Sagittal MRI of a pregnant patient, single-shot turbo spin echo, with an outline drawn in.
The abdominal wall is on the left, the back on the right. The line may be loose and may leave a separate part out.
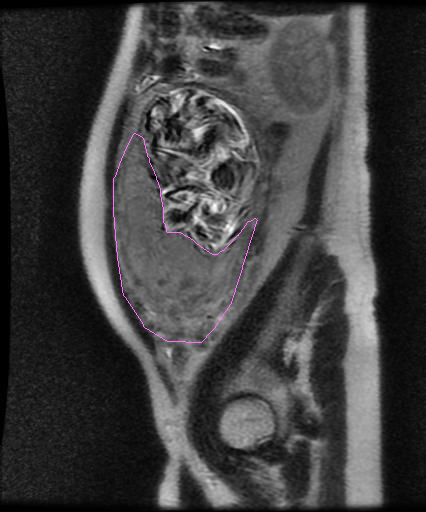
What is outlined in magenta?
The placenta accreta region of interest. It takes up about 6% of the picture's area.